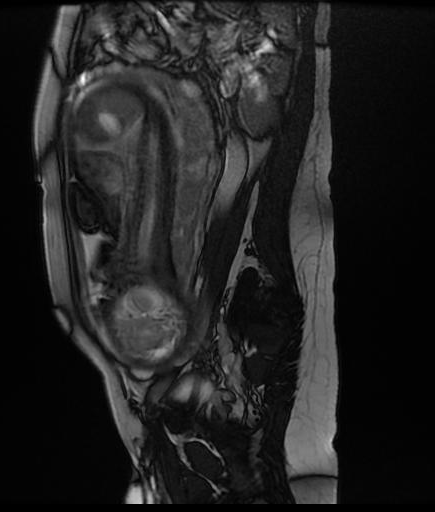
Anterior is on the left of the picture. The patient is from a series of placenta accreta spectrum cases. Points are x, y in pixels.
MRI of the pelvis in pregnancy, sagittal plane, balanced SSFP.
Placenta: (194, 132).
Paraspinal muscle: (270, 228).
Hip bone: (268, 316).
Subcutaneous fat: (305, 436).
Hip or thigh muscle: (163, 455).
Gluteal muscle: (273, 479).